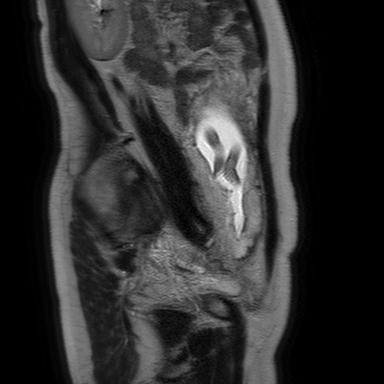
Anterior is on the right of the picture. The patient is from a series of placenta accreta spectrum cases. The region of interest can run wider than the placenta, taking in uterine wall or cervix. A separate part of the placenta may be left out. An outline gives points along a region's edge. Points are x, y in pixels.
Placental MRI, sagittal, single-shot turbo spin echo.
Position of the region of interest for placenta accreta: outline (250, 138) (250, 165) (246, 175) (244, 199) (246, 224) (237, 237) (233, 234) (233, 203) (229, 191) (213, 176) (206, 159) (198, 149) (187, 146) (186, 155) (200, 187) (211, 223) (210, 256) (221, 267) (236, 267) (244, 261) (262, 232) (265, 216) (264, 190).
The region spans about 35% of the picture's height. It fills about 3% of the picture.